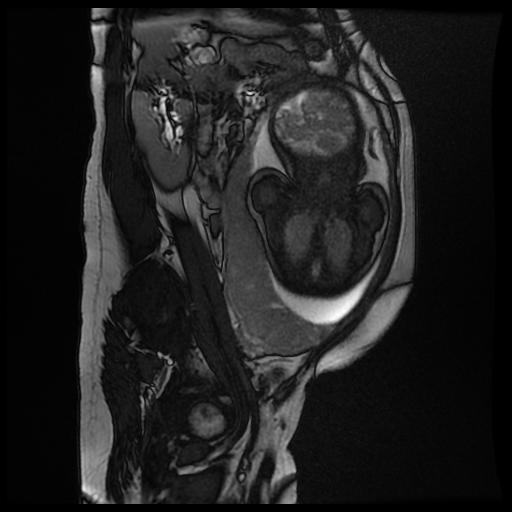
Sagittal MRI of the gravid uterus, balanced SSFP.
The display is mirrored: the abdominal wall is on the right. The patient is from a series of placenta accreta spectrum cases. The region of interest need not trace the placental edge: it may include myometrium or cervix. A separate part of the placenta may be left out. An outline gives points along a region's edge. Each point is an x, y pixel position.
Measurements: At its thickest the region of interest for placenta accreta measures about 25% of its long extent.
Region of interest for placenta accreta: outline (248, 141) (232, 160) (224, 197) (222, 277) (236, 332) (250, 361) (259, 356) (291, 356) (313, 347) (333, 325) (305, 322) (285, 304) (245, 207).